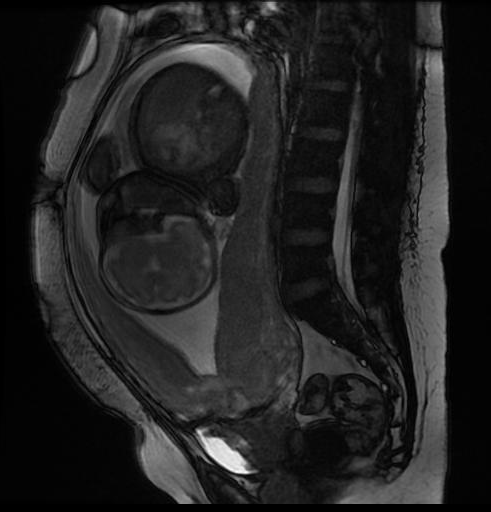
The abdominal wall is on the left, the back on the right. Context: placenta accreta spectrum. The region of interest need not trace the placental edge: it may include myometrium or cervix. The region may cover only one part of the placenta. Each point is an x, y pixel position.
Sagittal MRI of the gravid uterus.
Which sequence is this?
BTFE (balanced gradient echo).
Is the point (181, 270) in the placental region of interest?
No.
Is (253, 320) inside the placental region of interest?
Yes, it lies within the region.
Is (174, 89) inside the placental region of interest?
No.